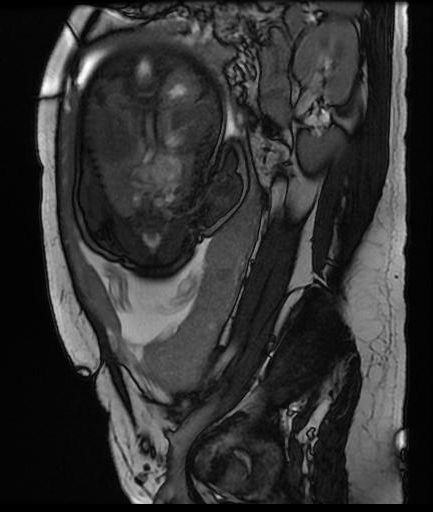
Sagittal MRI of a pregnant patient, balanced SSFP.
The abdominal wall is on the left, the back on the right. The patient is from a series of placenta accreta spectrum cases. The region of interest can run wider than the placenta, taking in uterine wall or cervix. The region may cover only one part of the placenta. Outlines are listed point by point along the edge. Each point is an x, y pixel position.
The placenta accreta region of interest takes up about 5% of the picture's area. It spans about 40% of the picture's height.
Placenta accreta region of interest: outline (251, 183) (258, 187) (261, 203) (258, 231) (215, 340) (193, 383) (181, 389) (151, 386) (123, 366) (107, 327) (92, 315) (62, 221) (66, 210) (124, 338) (133, 353) (142, 353) (178, 333) (186, 323) (204, 280) (211, 245) (247, 201).